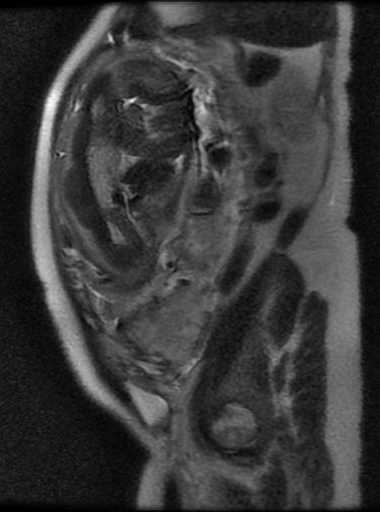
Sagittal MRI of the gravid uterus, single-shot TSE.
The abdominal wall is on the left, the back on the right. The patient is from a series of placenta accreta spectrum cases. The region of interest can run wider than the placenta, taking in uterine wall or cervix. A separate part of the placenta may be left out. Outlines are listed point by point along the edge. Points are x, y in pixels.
From top to bottom the region of interest for placenta accreta covers roughly 45% of the picture.
Region of interest for placenta accreta: outline 236,153 248,193 244,218 200,344 180,372 151,378 100,348 101,327 130,319 165,286 169,255 197,219 212,219 222,206.